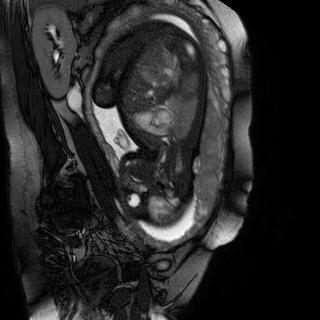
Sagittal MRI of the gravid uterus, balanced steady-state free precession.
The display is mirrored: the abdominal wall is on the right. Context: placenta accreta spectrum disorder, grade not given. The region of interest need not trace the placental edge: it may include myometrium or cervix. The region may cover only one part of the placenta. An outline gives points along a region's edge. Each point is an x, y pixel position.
The region of interest for placenta accreta fills about 3% of the picture.
Position of the region of interest for placenta accreta: outline 208,75 207,124 202,145 202,167 196,182 195,220 190,230 174,241 153,239 134,224 140,239 146,245 153,246 156,251 171,248 193,234 202,226 214,207 224,139 219,99 213,80.